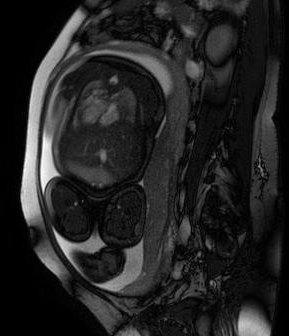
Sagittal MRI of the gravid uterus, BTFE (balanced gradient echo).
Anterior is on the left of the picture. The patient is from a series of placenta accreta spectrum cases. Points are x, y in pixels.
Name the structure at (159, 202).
Placenta.
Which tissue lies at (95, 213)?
Fetal limb.
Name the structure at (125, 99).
Fetal trunk.
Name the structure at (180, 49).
Maternal bowel.